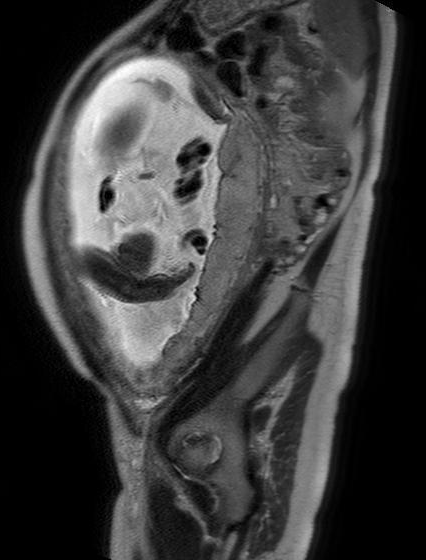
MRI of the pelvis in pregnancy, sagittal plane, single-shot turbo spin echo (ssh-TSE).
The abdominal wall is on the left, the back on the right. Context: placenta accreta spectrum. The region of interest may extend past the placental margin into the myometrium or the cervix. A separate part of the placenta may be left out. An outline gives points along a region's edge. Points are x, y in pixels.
At its thickest the region of interest for placenta accreta measures about 15% of its long extent.
Region of interest for placenta accreta: outline 243,111 263,135 268,174 255,243 231,299 192,368 169,388 144,391 126,382 162,362 169,340 188,319 214,239 214,210 224,175 222,141 232,119.